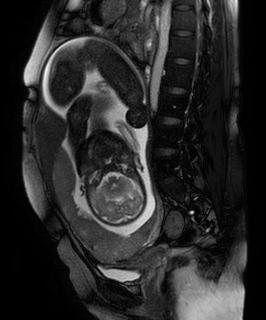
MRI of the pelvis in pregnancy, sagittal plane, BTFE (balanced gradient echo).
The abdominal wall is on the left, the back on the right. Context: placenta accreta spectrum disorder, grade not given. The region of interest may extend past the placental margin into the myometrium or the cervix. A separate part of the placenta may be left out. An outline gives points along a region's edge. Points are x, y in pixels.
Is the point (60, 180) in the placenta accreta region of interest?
Yes.
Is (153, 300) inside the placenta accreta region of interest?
No, it lies outside the region.
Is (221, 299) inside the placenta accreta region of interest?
No, it is outside.
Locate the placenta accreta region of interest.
Placenta accreta region of interest: outline (61, 148) (72, 166) (71, 196) (79, 216) (112, 234) (128, 236) (146, 223) (158, 205) (160, 225) (148, 244) (166, 246) (167, 258) (161, 266) (144, 272) (106, 267) (87, 250) (51, 198) (47, 184) (51, 156).